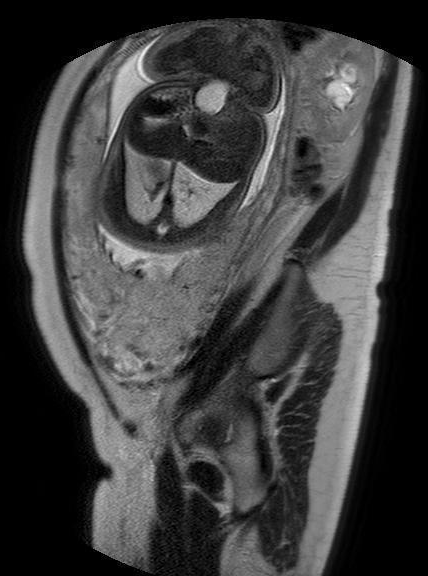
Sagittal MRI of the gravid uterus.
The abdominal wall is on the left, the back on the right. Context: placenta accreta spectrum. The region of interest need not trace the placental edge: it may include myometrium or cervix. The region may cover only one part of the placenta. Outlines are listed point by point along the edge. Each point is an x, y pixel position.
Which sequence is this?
Single-shot turbo spin echo (ssh-TSE).
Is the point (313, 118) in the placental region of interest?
No, it is outside.
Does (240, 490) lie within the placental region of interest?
No, it lies outside the region.
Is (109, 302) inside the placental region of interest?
Yes.
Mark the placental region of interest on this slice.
Placental region of interest: outline (109, 69) (94, 200) (116, 269) (168, 282) (190, 258) (216, 246) (261, 193) (273, 194) (208, 325) (176, 369) (147, 385) (101, 362) (71, 295) (61, 228) (59, 192) (74, 122) (90, 81).